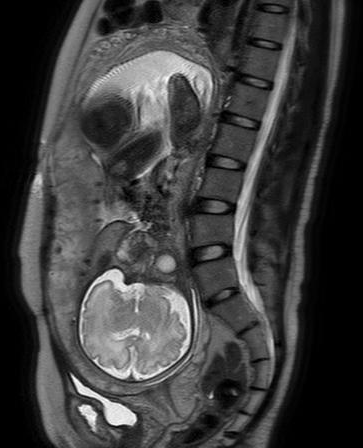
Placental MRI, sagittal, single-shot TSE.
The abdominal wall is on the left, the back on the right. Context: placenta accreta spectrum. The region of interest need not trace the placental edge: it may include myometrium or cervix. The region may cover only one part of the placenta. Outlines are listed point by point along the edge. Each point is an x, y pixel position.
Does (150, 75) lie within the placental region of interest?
No, it lies outside the region.
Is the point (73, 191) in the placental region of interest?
Yes.
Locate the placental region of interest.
Placental region of interest: outline (73, 103) (99, 188) (80, 254) (69, 338) (88, 369) (103, 379) (133, 387) (157, 385) (190, 368) (197, 390) (189, 418) (177, 424) (156, 421) (139, 408) (90, 385) (61, 343) (49, 299) (49, 177) (56, 136).